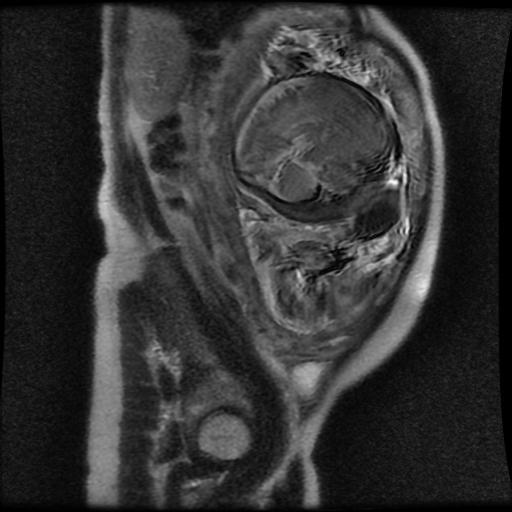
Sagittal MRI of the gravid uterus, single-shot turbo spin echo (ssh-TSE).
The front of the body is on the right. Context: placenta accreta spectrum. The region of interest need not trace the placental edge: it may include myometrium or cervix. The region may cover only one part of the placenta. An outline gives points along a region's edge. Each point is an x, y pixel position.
Placenta accreta region of interest: outline 276,21 242,24 230,34 187,79 183,106 195,218 206,250 265,348 297,358 328,332 289,331 268,320 225,182 228,113 243,80 258,69 259,50.
The region fills about 5% of the picture. It spans about 65% of the picture's height.